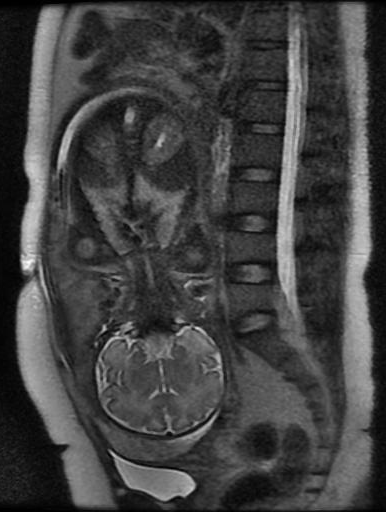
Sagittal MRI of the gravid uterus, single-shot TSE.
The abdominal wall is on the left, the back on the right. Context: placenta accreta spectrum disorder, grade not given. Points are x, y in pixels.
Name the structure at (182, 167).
Fetal trunk.
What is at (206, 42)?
Maternal bowel.
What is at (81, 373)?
Placenta.
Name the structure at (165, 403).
Fetal brain.